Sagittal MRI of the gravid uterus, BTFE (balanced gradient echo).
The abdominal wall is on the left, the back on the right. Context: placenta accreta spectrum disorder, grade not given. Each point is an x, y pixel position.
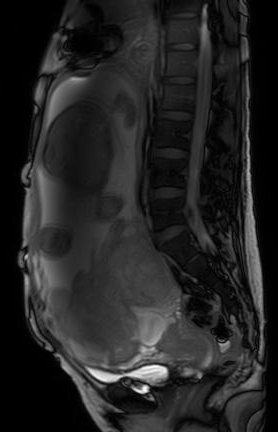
{"maternal bowel": "(96, 50)", "maternal vertebral body": "(178, 63), (161, 135) and (165, 213)", "fetal trunk": "(95, 142)", "placenta": "(131, 255)", "amniotic fluid": "(48, 270)", "cervix": "(153, 326)"}